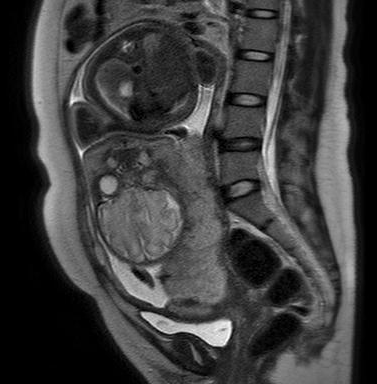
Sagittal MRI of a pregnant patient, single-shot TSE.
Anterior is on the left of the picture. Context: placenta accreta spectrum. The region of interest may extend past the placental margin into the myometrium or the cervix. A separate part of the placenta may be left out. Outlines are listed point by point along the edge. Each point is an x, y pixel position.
From top to bottom the placental region of interest covers roughly 50% of the picture.
{"placental region of interest": "outline (194, 137) (213, 149) (211, 165) (225, 204) (228, 266) (264, 311) (252, 329) (243, 330) (225, 316) (173, 315) (163, 306) (169, 300) (161, 287) (161, 269) (182, 244) (189, 221) (181, 143)"}